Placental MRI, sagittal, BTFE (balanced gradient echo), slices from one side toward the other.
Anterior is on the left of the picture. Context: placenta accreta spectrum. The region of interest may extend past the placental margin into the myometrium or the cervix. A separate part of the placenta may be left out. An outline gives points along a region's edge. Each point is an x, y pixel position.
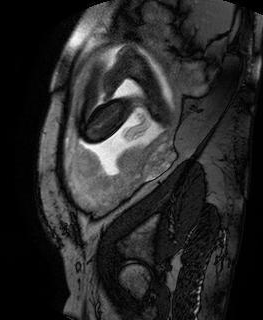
Image 1: placenta accreta region of interest, outline (168, 133) (165, 142) (146, 158) (145, 176) (134, 193) (100, 219) (77, 208) (63, 180) (68, 146) (82, 146) (113, 178) (120, 172) (116, 160) (122, 154) (134, 148) (147, 149).
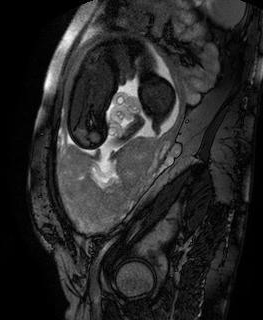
Image 2: region of interest, outline (137, 138) (173, 139) (142, 197) (111, 232) (88, 235) (72, 227) (53, 185) (53, 163) (60, 150) (72, 148) (84, 155) (90, 162) (88, 175) (102, 196) (109, 198) (111, 185) (121, 181) (117, 155) (125, 143).
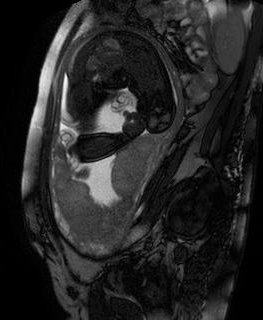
Image 3: region of interest, outline (151, 135) (173, 138) (138, 198) (121, 243) (105, 259) (87, 257) (62, 236) (52, 218) (48, 192) (51, 142) (55, 139) (70, 177) (86, 187) (90, 202) (112, 211) (125, 197) (117, 193) (112, 178) (118, 154) (139, 138).
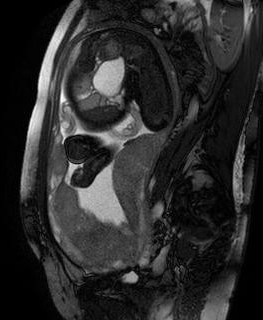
Image 4: region of interest, outline (56, 130) (67, 162) (63, 180) (76, 195) (76, 206) (86, 216) (91, 213) (97, 224) (113, 224) (117, 229) (129, 219) (115, 189) (115, 164) (120, 153) (134, 140) (164, 133) (146, 192) (150, 245) (145, 264) (110, 274) (85, 273) (58, 246) (49, 229) (44, 173) (47, 148).
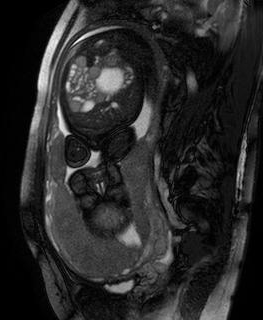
Image 5: region of interest, outline (59, 133) (64, 150) (64, 188) (81, 215) (84, 229) (137, 251) (143, 243) (123, 163) (145, 138) (152, 138) (152, 172) (167, 227) (166, 247) (159, 258) (130, 272) (93, 280) (59, 257) (48, 239) (43, 204) (46, 154) (50, 141).
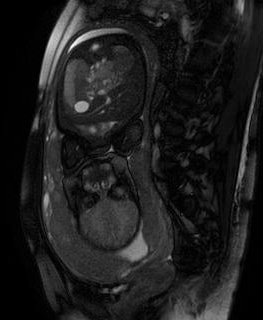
Image 6: region of interest, outline (146, 112) (152, 129) (150, 161) (153, 182) (171, 220) (173, 237) (170, 252) (154, 263) (170, 263) (172, 276) (159, 289) (142, 289) (130, 279) (107, 283) (82, 279) (66, 266) (53, 249) (43, 222) (44, 143) (54, 135) (58, 138) (60, 183) (71, 222) (81, 241) (98, 253) (136, 266) (147, 258) (150, 247) (142, 231) (144, 220) (139, 185) (132, 167) (132, 156) (142, 146) (145, 130) (143, 116); outline (128, 23) (131, 23) (144, 31) (156, 46) (158, 71) (150, 95) (148, 93) (150, 66) (145, 44) (126, 26).
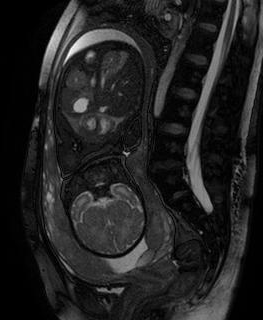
Image 7: region of interest, outline (49, 120) (55, 148) (59, 204) (73, 242) (84, 255) (105, 263) (117, 276) (131, 271) (147, 247) (146, 194) (126, 161) (138, 147) (144, 127) (147, 137) (145, 174) (173, 219) (170, 250) (153, 264) (168, 261) (171, 263) (175, 273) (165, 287) (157, 289) (134, 283) (102, 285) (82, 281) (63, 268) (44, 230) (40, 215) (42, 137).
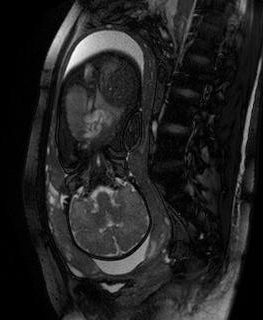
Image 8: region of interest, outline (46, 140) (52, 144) (64, 177) (59, 189) (60, 209) (71, 242) (104, 275) (115, 277) (128, 273) (146, 259) (152, 214) (142, 187) (133, 172) (131, 157) (140, 151) (147, 141) (147, 166) (167, 214) (169, 237) (160, 256) (167, 265) (167, 277) (146, 287) (131, 285) (131, 279) (95, 279) (75, 274) (63, 258) (51, 233) (46, 206).